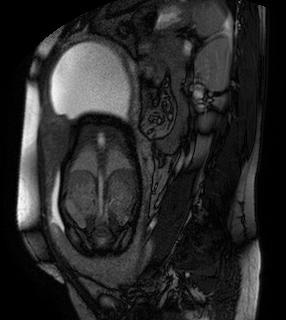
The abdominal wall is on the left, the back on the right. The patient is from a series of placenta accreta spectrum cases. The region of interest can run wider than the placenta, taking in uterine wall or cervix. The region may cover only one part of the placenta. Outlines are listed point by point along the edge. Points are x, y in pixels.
Sagittal MRI of the gravid uterus, balanced turbo field echo, slices from one side toward the other.
Image 1: placental region of interest, outline 147,204 145,252 141,265 131,281 118,286 110,287 72,272 48,234 50,224 59,229 64,239 79,255 92,259 116,257 130,249 143,207.
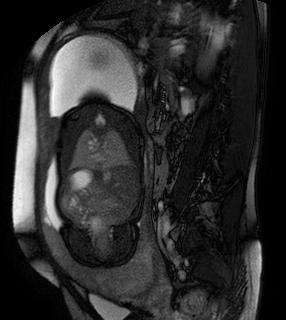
Image 2: region of interest, outline 152,189 151,222 169,280 167,297 155,306 136,307 118,303 87,289 66,272 45,244 41,227 42,210 47,224 55,231 78,265 102,270 130,263 141,231 144,196.
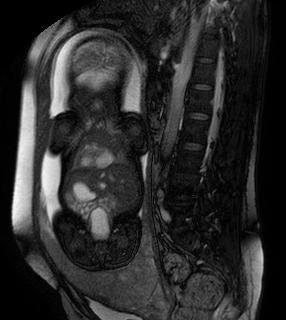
Image 3: region of interest, outline 149,185 157,252 162,272 172,289 166,311 154,318 115,310 76,288 49,257 38,223 39,192 43,195 43,212 54,240 61,253 75,268 104,272 130,267 139,252 143,209.
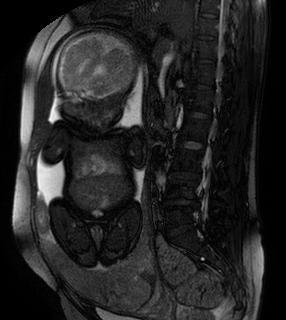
Image 4: region of interest, outline 148,176 152,249 157,271 171,292 170,309 157,315 120,314 76,295 42,257 31,227 33,205 37,196 44,202 49,234 74,263 89,271 107,273 132,255 140,242 142,194.
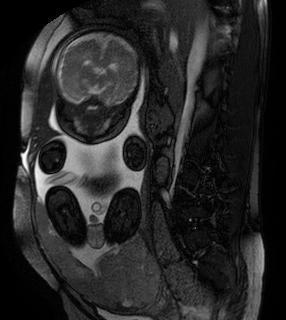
Image 5: region of interest, outline 148,181 152,241 172,300 171,310 155,317 119,313 89,301 55,268 38,238 35,223 37,197 53,233 81,265 97,274 105,257 117,253 141,231.
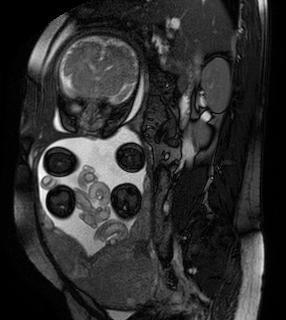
Image 6: region of interest, outline 148,175 158,280 153,296 144,305 114,310 76,287 60,266 46,240 36,202 60,233 80,244 86,259 108,242 128,240.
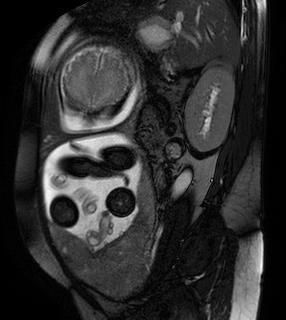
Image 7: region of interest, outline 146,157 155,208 144,279 135,293 125,298 104,297 76,277 62,259 51,240 47,220 89,244 95,253 123,237 138,211 137,194.
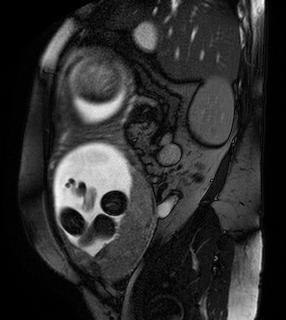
Image 8: region of interest, outline 133,158 141,163 154,199 153,229 146,251 126,277 107,281 85,272 75,263 57,230 58,228 71,244 77,245 88,254 94,255 106,248 114,240 128,209.
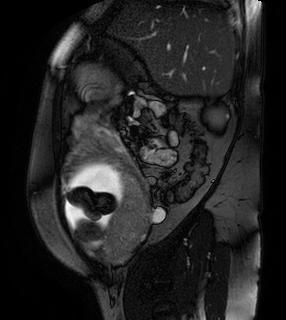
Image 9: region of interest, outline 121,162 132,164 144,180 150,225 147,238 140,247 127,259 112,263 94,258 86,248 89,244 99,243 106,225 122,201 124,193 119,175.